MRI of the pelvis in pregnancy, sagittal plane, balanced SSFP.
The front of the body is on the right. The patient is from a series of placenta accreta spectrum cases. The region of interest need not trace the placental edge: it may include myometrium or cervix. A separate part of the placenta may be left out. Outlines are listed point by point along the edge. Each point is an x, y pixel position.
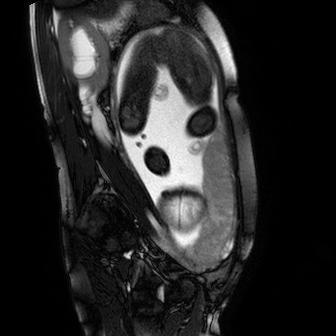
{"region of interest for placenta accreta": "outline 226,126 220,126 205,152 206,214 201,235 176,250 196,270 214,268 233,246 236,182"}
The region is at most about 25% as thick as it is long.